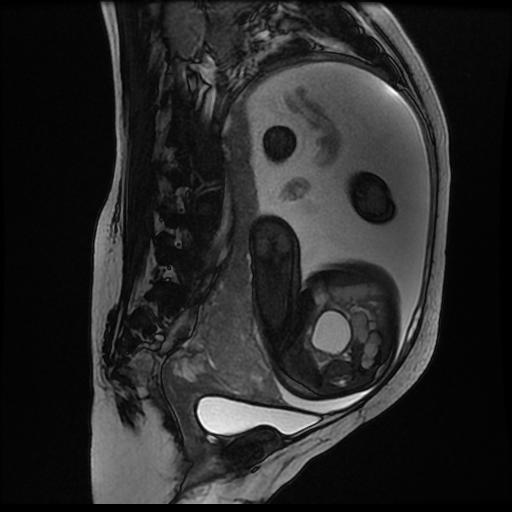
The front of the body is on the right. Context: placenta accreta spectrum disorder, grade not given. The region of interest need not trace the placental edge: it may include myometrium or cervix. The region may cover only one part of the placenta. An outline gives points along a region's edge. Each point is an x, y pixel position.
Sagittal MRI of the gravid uterus, balanced steady-state free precession.
The placenta accreta region of interest takes up about 5% of the picture's area. At its thickest the region measures about 25% of its long extent.
Position of the placenta accreta region of interest: outline (242, 90) (227, 114) (223, 137) (233, 191) (233, 233) (226, 261) (215, 270) (192, 333) (165, 360) (162, 383) (174, 404) (204, 395) (283, 404) (250, 328) (247, 229) (257, 210).